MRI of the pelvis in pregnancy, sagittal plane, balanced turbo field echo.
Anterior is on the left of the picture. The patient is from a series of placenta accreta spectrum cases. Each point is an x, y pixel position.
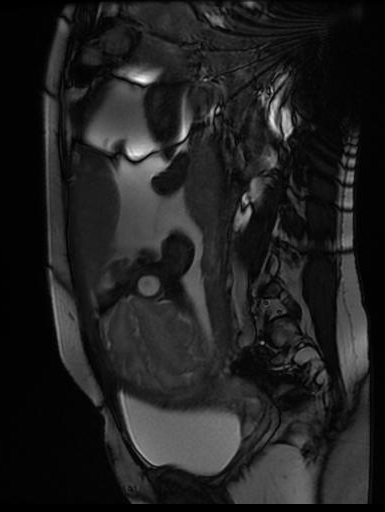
Maternal bowel: (261, 64).
Amniotic fluid: (122, 116) and (151, 218).
Paraspinal muscle: (308, 163) and (317, 227).
Placenta: (88, 198) and (76, 246).
Iliopsoas muscle: (252, 246).
Maternal bladder: (202, 442).